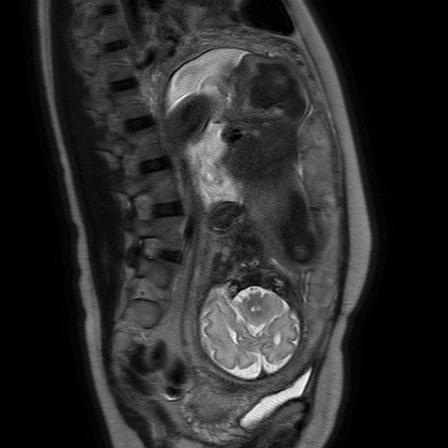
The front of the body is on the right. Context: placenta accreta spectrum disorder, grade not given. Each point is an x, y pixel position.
MRI of the pelvis in pregnancy, sagittal plane, single-shot fast spin echo.
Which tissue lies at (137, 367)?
Rectum or sigmoid colon.
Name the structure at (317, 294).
Placenta.
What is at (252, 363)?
Fetal brain.
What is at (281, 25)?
Maternal bowel.
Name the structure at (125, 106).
Maternal vertebral body.